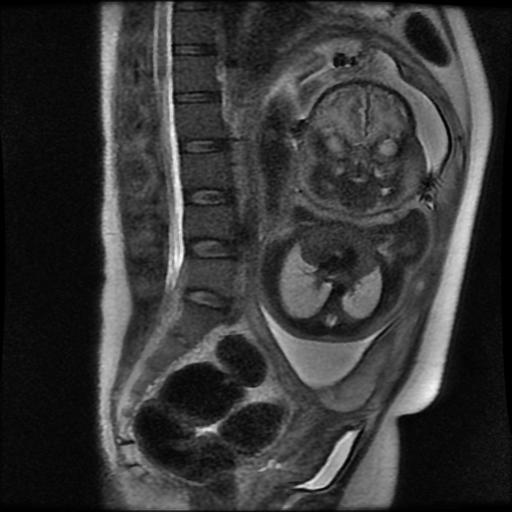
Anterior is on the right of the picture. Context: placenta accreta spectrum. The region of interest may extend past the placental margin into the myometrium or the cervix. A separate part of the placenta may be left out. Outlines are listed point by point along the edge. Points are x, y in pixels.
Sagittal MRI of the gravid uterus, single-shot TSE.
The region of interest for placenta accreta fills about 5% of the picture.
Region of interest for placenta accreta: outline 396,44 409,81 430,97 448,128 448,158 437,200 437,245 433,261 420,279 404,313 358,367 344,379 298,398 296,413 266,463 282,473 305,477 316,472 344,432 363,423 384,400 411,353 442,266 462,180 462,131 442,89 407,50.